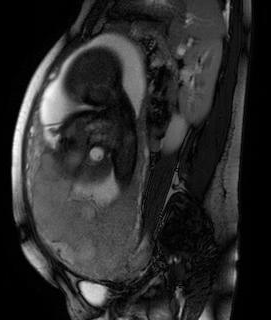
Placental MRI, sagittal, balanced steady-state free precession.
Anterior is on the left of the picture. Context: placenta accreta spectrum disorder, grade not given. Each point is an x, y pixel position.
Maternal bowel: (167, 56).
Fetal trunk: (96, 86).
Maternal kidney: (188, 110).
Fetal limb: (123, 164).
Iliopsoas muscle: (161, 180).
Placenta: (55, 201).
Maternal bladder: (95, 294).